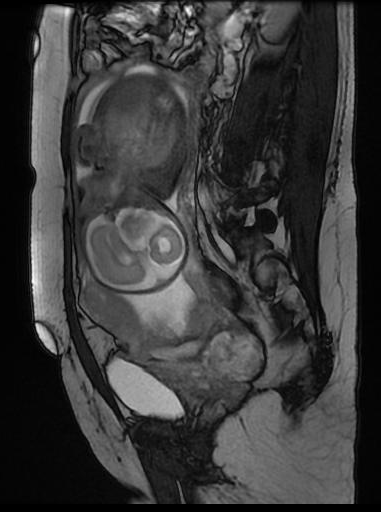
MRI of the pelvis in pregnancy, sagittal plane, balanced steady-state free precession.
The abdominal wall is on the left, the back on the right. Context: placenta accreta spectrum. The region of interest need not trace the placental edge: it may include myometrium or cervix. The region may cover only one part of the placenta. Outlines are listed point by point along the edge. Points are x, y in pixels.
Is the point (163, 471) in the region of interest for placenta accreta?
No, it lies outside the region.
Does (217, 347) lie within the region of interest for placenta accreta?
Yes.
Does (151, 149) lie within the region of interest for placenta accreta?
No.
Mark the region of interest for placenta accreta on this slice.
Region of interest for placenta accreta: outline 190,180 201,258 209,277 227,308 252,328 263,346 260,373 251,379 251,389 232,410 218,417 187,413 158,379 119,355 116,337 90,316 77,295 82,259 95,282 114,293 149,331 178,336 185,330 188,304 197,299 184,276 192,246 178,209 178,196.